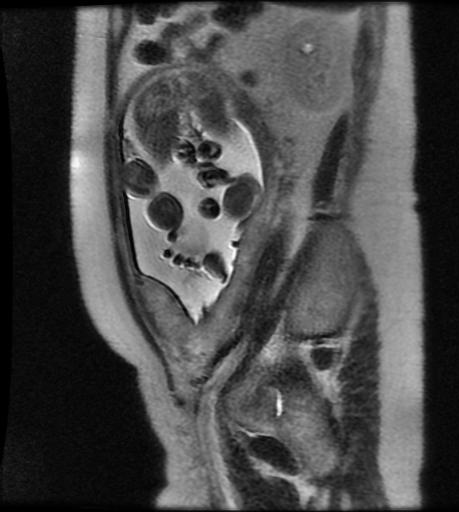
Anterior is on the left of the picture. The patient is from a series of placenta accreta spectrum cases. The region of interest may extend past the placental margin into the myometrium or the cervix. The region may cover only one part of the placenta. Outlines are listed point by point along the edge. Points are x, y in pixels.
Sagittal MRI of a pregnant patient.
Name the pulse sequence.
Single-shot turbo spin echo (ssh-TSE).
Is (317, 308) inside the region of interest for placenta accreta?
No.
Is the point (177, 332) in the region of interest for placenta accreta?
Yes, it is inside.
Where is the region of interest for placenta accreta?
Region of interest for placenta accreta: outline (255, 207) (268, 207) (272, 220) (240, 325) (230, 347) (199, 383) (189, 378) (165, 350) (139, 298) (136, 282) (139, 275) (164, 285) (174, 294) (194, 326) (202, 327) (231, 283) (243, 236).